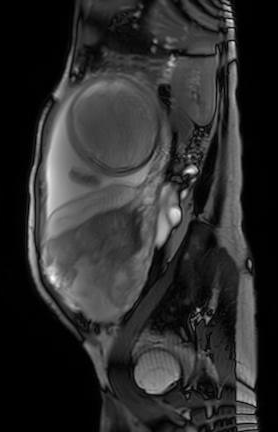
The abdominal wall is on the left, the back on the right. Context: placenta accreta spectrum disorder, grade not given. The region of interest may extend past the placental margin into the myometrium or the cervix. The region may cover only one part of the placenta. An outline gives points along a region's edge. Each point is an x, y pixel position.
Sagittal MRI of the gravid uterus, BTFE (balanced gradient echo).
Placental region of interest: outline (117, 185) (156, 187) (156, 224) (137, 298) (115, 320) (102, 320) (73, 310) (49, 284) (40, 266) (38, 234) (56, 210).
The region spans about 30% of the picture's height. It takes up about 10% of the picture's area.